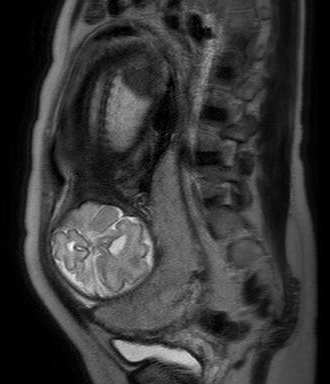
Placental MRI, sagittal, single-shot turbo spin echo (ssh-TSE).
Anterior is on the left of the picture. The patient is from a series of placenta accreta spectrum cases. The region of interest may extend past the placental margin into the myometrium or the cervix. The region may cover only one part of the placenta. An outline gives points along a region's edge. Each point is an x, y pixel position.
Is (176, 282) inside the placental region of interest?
Yes, it lies within the region.
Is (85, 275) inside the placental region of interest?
No, it lies outside the region.
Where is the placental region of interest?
Placental region of interest: outline (171, 151) (179, 155) (181, 191) (202, 258) (205, 293) (188, 323) (166, 338) (131, 337) (99, 323) (91, 312) (133, 297) (158, 273) (161, 254) (153, 225) (153, 179).